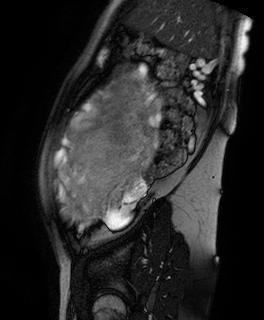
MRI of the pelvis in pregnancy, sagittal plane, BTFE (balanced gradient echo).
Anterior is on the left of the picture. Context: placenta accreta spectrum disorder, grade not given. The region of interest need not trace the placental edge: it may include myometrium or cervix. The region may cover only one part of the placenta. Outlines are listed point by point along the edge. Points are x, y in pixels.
Region of interest for placenta accreta: outline 145,65 156,86 159,104 153,164 108,203 86,232 73,232 61,219 55,193 57,146 69,121 88,99.
From top to bottom the region covers roughly 50% of the picture. It fills about 13% of the picture.